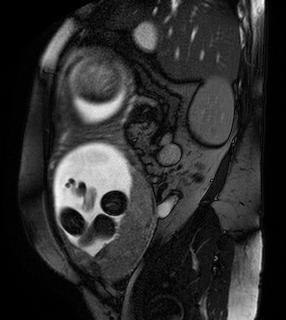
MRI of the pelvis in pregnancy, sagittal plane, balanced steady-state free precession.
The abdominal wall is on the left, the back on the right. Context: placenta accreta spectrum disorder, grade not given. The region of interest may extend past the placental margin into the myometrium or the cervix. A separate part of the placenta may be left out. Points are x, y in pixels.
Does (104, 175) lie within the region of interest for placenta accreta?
No, it lies outside the region.
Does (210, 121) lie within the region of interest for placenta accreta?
No, it lies outside the region.
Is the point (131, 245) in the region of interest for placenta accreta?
Yes.